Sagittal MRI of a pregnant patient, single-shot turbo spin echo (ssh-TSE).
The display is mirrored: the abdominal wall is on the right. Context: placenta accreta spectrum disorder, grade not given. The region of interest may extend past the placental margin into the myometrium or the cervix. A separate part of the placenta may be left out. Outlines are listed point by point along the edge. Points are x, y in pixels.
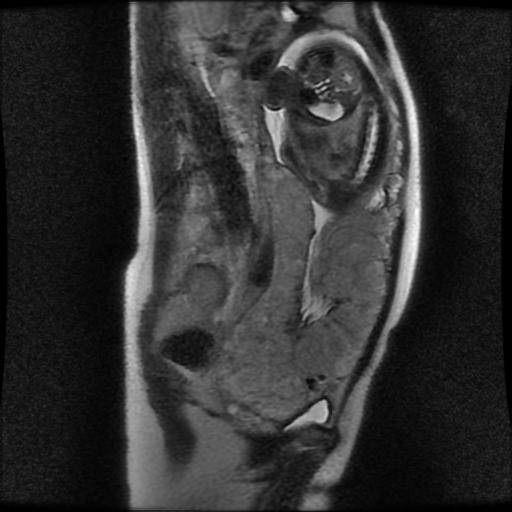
From top to bottom the region of interest for placenta accreta covers roughly 50% of the picture. At its thickest the region measures about 40% of its long extent.
Region of interest for placenta accreta: outline (275, 162) (263, 163) (274, 250) (270, 280) (257, 302) (227, 327) (221, 355) (220, 384) (229, 410) (256, 426) (278, 425) (347, 373) (376, 314) (396, 219) (379, 204) (326, 223) (313, 271) (314, 286) (332, 295) (330, 308) (307, 321) (300, 310) (309, 205) (291, 172).